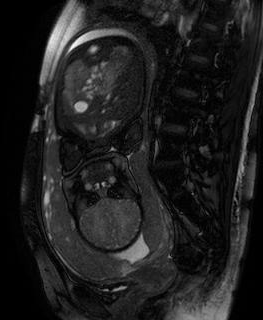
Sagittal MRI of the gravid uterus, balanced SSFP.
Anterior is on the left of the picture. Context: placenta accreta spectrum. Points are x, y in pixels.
Position of the fetal trunk: (128, 83).
Position of the maternal vertebral body: (182, 111).
Position of the placenta: (142, 171).
Position of the fetal face or neck: (98, 174).
Position of the fetal brain: (129, 209) and (89, 225).